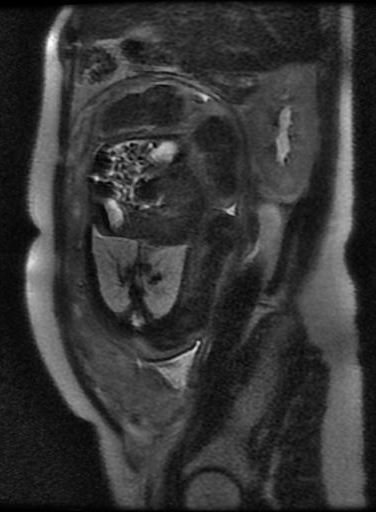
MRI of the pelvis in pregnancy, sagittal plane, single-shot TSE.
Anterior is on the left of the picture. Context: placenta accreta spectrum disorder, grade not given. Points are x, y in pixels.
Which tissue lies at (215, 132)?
Fetal limb.
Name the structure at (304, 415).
Gluteal muscle.
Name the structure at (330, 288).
Subcutaneous fat.
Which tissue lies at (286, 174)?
Maternal kidney.